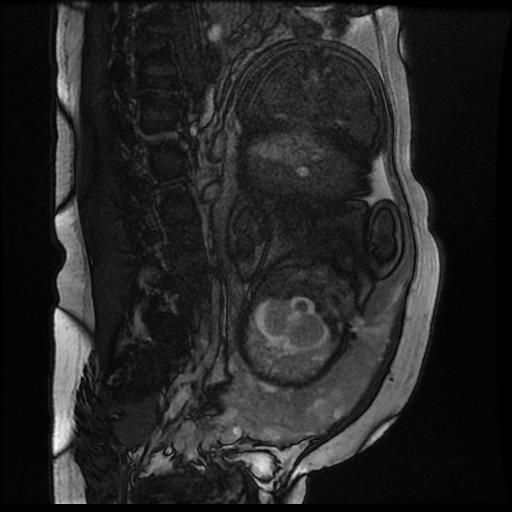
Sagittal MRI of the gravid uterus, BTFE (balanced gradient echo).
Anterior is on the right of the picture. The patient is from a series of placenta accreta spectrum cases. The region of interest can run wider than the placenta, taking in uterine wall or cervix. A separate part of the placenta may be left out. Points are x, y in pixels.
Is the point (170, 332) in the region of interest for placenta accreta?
No.
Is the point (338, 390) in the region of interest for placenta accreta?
Yes, it lies within the region.
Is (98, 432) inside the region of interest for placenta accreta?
No, it is outside.